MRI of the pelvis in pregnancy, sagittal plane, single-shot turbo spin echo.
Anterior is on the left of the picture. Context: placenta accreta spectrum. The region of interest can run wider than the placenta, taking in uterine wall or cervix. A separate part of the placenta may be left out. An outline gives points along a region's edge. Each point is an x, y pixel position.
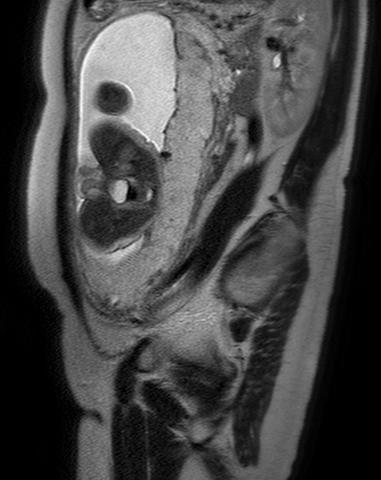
Position of the placenta accreta region of interest: outline (175, 10) (208, 26) (224, 49) (233, 76) (225, 153) (172, 268) (138, 311) (114, 316) (92, 304) (76, 242) (108, 267) (150, 244) (166, 197) (166, 137) (179, 101).
- The region fills about 8% of the picture.